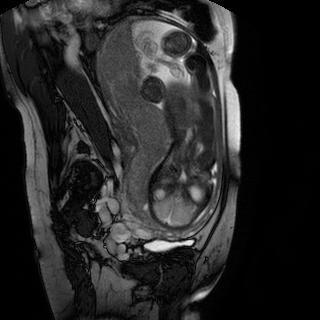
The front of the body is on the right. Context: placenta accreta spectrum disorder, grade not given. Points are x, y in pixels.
Sagittal MRI of a pregnant patient, balanced steady-state free precession.
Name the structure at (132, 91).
Placenta.
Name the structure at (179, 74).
Amniotic fluid.
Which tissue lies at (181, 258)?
Pubic bone.
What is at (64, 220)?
Rectum or sigmoid colon.
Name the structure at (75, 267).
Gluteal muscle.